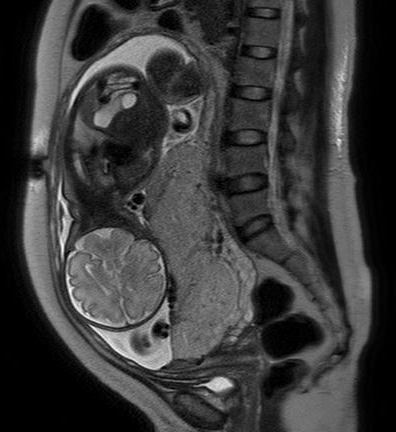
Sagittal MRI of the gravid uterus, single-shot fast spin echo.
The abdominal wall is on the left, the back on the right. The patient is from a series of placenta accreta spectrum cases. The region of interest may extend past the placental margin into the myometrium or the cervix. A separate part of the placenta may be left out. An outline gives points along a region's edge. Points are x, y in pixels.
Placental region of interest: outline 198,138 210,140 219,209 254,264 250,322 236,342 237,347 254,347 261,359 252,376 181,379 157,374 170,368 173,359 175,280 149,227 148,191 162,156.
The region is at most about 35% as thick as it is long.